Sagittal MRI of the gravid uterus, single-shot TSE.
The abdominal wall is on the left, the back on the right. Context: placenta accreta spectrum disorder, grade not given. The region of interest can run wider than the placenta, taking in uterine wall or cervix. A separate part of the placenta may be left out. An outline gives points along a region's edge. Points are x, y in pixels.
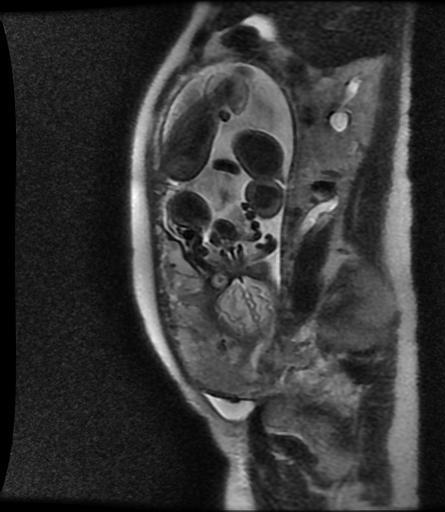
Position of the region of interest for placenta accreta: outline 156,228 178,246 202,280 219,332 240,347 253,364 276,337 285,301 285,269 292,259 288,329 305,350 283,389 264,397 229,397 190,386 179,365 161,289.
The region takes up about 5% of the picture's area. From top to bottom the region covers roughly 35% of the picture.